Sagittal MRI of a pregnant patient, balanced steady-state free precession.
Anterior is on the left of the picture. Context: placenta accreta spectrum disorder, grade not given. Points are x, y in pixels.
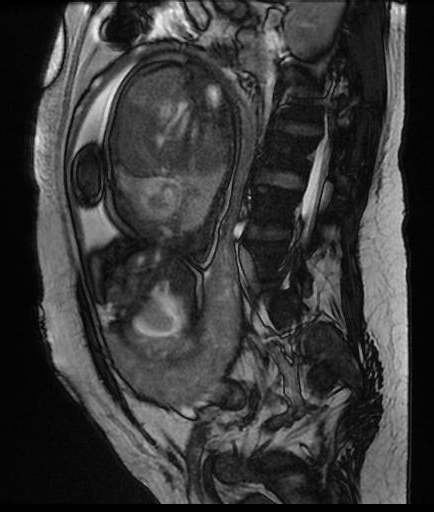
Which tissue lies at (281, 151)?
Maternal vertebral body.
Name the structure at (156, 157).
Fetal trunk.
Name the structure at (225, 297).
Placenta.
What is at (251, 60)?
Maternal bowel.